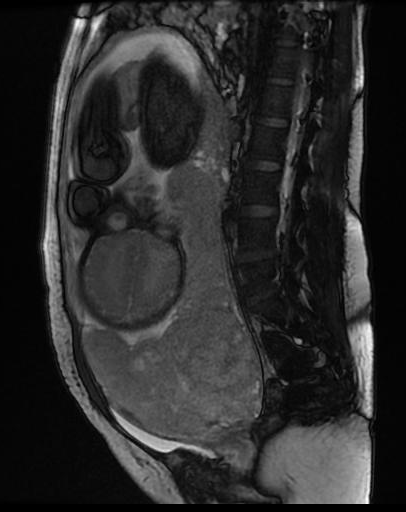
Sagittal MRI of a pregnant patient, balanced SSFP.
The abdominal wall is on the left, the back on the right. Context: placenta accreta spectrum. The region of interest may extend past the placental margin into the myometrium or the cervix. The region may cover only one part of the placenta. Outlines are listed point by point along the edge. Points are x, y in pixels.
The placental region of interest takes up about 13% of the picture's area.
Position of the placental region of interest: outline 207,72 228,134 220,209 226,259 239,313 262,364 249,424 230,443 213,448 163,438 121,417 87,357 85,332 106,328 140,346 163,330 181,300 191,260 168,194 169,175 203,137.